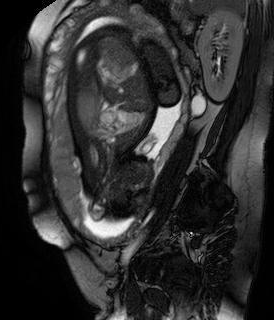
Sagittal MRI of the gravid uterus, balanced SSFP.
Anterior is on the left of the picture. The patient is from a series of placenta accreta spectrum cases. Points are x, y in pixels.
Fetal trunk: (112, 47) and (116, 76).
Subcutaneous fat: (240, 166).
Placenta: (69, 186).
Amniotic fluid: (101, 226).